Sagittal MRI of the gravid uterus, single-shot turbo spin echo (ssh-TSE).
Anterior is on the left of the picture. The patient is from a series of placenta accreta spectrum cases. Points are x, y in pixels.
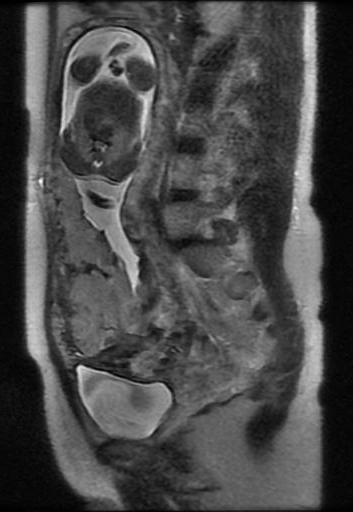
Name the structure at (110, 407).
Maternal bladder.
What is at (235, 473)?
Gluteal muscle.
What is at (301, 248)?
Subcutaneous fat.
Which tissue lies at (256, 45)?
Paraspinal muscle.
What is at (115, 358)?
Myometrium.